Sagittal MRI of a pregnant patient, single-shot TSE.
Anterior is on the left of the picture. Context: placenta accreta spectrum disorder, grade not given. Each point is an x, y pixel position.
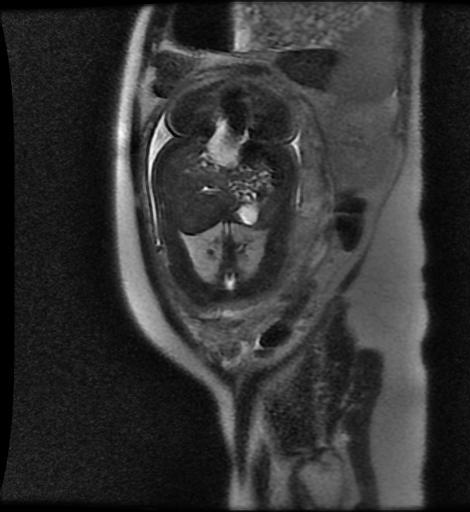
Maternal bowel: (213, 35) and (350, 229).
Maternal liver: (362, 43).
Fetal trunk: (222, 154) and (184, 189).
Myometrium: (290, 292).